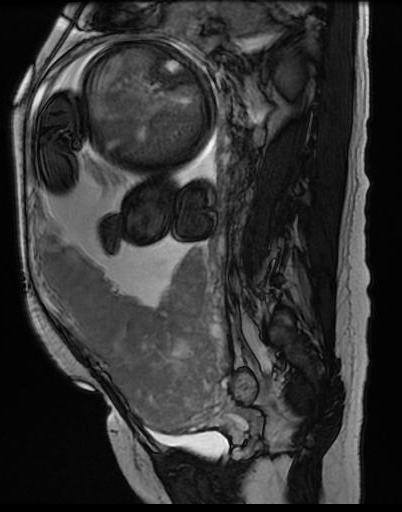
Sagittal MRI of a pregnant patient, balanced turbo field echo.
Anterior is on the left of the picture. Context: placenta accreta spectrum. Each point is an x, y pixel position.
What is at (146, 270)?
Amniotic fluid.
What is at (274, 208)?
Iliopsoas muscle.
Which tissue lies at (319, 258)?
Paraspinal muscle.
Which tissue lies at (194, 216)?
Fetal limb.
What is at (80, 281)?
Placenta.